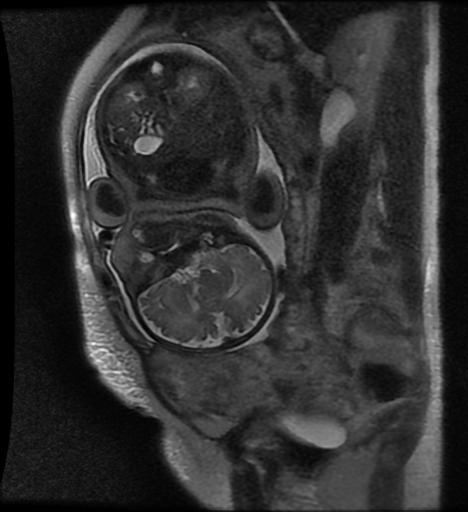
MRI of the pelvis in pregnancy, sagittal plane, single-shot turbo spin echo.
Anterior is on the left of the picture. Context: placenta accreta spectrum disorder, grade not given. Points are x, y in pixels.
{"maternal bowel": "(308, 93)", "paraspinal muscle": "(402, 177) and (400, 233)", "iliopsoas muscle": "(344, 179) and (329, 257)", "fetal face or neck": "(158, 237)", "placenta": "(259, 385)", "subcutaneous fat": "(208, 470)"}